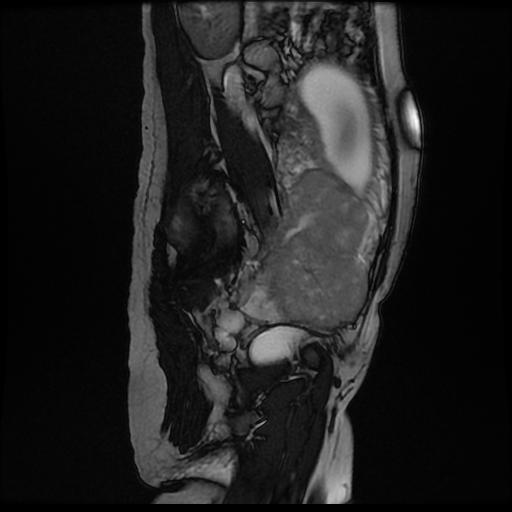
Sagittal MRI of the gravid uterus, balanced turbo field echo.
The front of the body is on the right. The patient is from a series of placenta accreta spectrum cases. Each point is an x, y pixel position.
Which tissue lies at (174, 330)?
Gluteal muscle.
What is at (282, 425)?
Hip or thigh muscle.
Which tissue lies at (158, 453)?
Subcutaneous fat.
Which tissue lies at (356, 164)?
Amniotic fluid.
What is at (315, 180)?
Placenta.